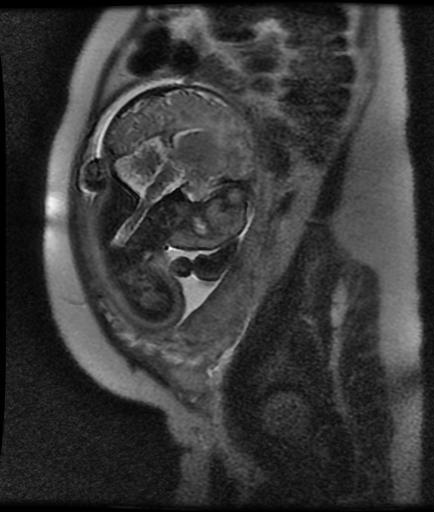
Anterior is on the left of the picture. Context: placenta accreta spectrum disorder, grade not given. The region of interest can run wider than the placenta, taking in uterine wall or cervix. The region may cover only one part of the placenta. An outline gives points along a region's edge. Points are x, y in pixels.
Sagittal MRI of the gravid uterus, single-shot turbo spin echo.
The placental region of interest spans about 40% of the picture's height. It is at most about 25% as thick as it is long.
Position of the placental region of interest: outline 265,167 272,174 271,242 238,333 212,364 195,366 160,354 153,348 185,326 241,248.